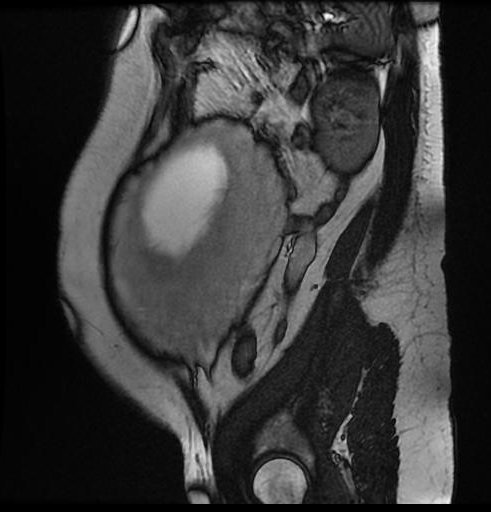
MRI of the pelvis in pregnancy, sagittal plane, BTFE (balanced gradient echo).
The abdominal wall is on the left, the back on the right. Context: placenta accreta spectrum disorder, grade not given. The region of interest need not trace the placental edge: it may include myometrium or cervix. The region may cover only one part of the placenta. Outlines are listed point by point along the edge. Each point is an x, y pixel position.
- From top to bottom the placental region of interest covers roughly 45% of the picture.
Position of the placental region of interest: outline 213,118 241,126 260,142 281,179 285,215 272,266 256,291 210,354 191,356 150,340 122,309 114,213 129,181 164,149 143,197 148,250 171,257 192,252 227,188 226,156 211,142 174,143.